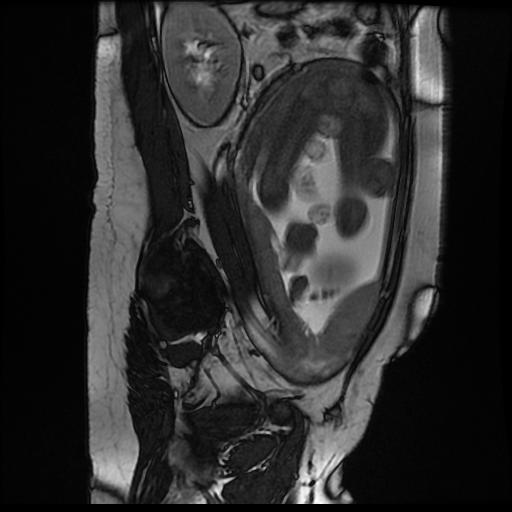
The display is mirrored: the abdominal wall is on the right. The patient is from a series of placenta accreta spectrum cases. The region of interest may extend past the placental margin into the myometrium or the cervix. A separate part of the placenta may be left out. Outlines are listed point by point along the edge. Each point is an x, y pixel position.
Placental MRI, sagittal, two sequences at about the same level.
Image 1, balanced steady-state free precession: placenta accreta region of interest, outline 235,177 246,237 279,340 285,377 297,385 327,377 348,362 380,286 368,285 352,293 331,312 318,334 306,340 277,273 268,245 267,222.
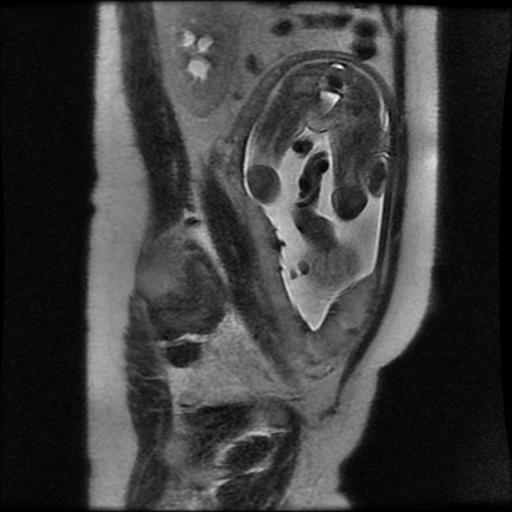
Image 2, single-shot TSE: region of interest, outline 247,200 253,279 274,340 290,367 313,379 326,375 369,319 376,275 348,289 319,330 315,334 309,331 289,306 281,287 270,227 257,205.